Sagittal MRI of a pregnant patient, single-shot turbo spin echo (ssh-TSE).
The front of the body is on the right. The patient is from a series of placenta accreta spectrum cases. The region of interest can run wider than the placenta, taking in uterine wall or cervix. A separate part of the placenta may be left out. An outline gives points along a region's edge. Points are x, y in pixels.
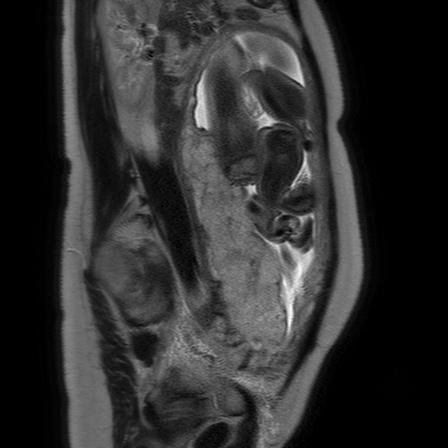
Measurements: The region of interest for placenta accreta takes up about 6% of the picture's area. It spans about 50% of the picture's height.
Region of interest for placenta accreta: outline 202,131 179,134 179,168 215,318 228,353 253,360 274,356 285,332 276,259 254,232 244,198 221,177 211,137.